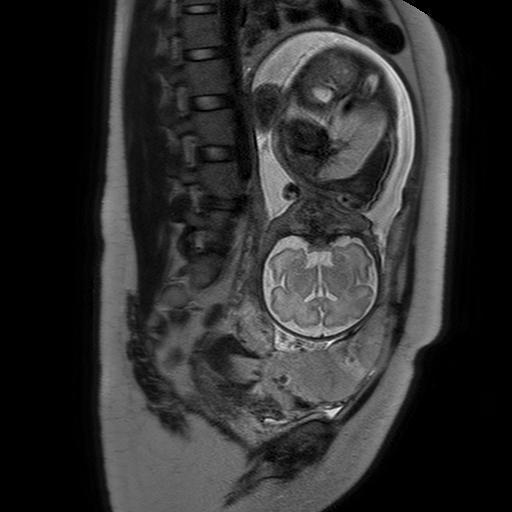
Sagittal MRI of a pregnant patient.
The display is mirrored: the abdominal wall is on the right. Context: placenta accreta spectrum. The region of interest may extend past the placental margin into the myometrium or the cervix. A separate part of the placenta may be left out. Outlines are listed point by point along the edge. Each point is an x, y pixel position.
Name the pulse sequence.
Single-shot turbo spin echo.
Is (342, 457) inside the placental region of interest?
No.
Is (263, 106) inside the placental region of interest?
No.
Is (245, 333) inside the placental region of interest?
Yes, it is inside.
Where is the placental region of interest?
Placental region of interest: outline (406, 206) (390, 232) (377, 307) (329, 350) (272, 347) (272, 327) (255, 282) (257, 221) (250, 212) (246, 247) (232, 294) (201, 348) (209, 367) (232, 392) (275, 418) (294, 418) (310, 408) (337, 406) (352, 396) (385, 337) (392, 271) (406, 229).